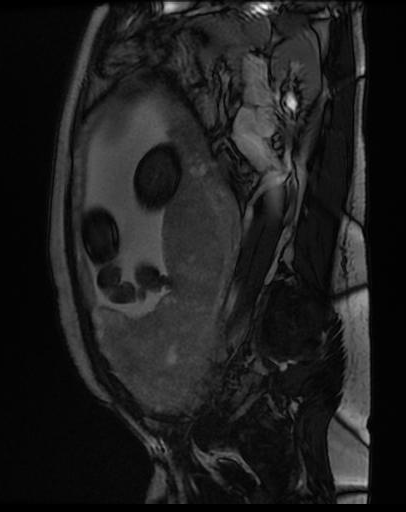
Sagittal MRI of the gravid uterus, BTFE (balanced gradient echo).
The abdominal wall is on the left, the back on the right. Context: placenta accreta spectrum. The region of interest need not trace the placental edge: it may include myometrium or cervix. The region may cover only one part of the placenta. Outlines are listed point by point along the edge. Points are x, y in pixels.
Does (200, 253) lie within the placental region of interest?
Yes, it is inside.
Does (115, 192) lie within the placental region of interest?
No, it lies outside the region.
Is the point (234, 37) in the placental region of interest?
No, it lies outside the region.
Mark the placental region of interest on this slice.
Placental region of interest: outline 179,114 200,121 237,201 241,236 219,306 216,363 198,397 175,414 143,407 118,387 84,304 83,275 96,306 120,317 153,311 173,290 162,234 165,208 183,171.